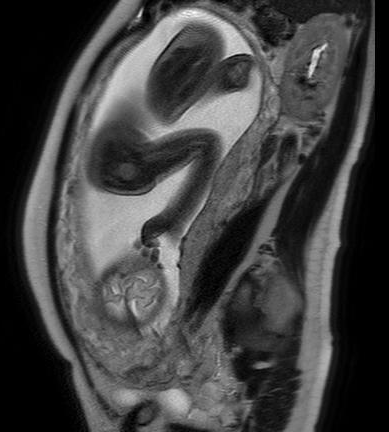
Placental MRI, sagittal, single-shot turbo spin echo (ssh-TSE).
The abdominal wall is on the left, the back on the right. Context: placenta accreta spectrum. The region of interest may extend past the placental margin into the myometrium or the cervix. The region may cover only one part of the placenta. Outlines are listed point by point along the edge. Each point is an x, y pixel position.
The placental region of interest spans about 60% of the picture's height. It fills about 7% of the picture.
{"placental region of interest": "outline 244,135 250,162 250,184 243,202 228,214 217,230 194,277 185,304 185,321 191,344 185,373 169,384 131,388 109,376 85,351 75,328 75,243 94,308 103,323 143,335 157,335 164,331 179,297 182,243 205,208 214,188 219,166"}